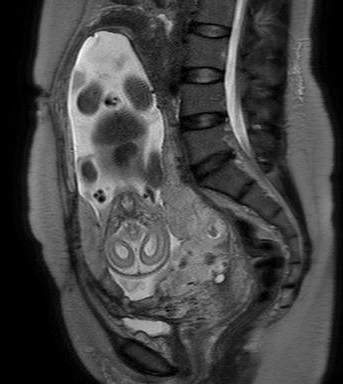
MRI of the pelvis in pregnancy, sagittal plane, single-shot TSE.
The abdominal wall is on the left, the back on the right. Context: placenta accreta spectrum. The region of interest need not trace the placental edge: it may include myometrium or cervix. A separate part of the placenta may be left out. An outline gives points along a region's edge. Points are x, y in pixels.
- From top to bottom the placenta accreta region of interest covers roughly 50% of the picture.
- It takes up about 11% of the picture's area.
Position of the placenta accreta region of interest: outline (168, 128) (200, 189) (234, 225) (249, 270) (250, 286) (242, 308) (209, 328) (113, 315) (86, 282) (71, 229) (77, 194) (95, 217) (99, 253) (109, 278) (128, 301) (153, 296) (155, 277) (185, 239) (171, 231) (165, 213) (163, 145).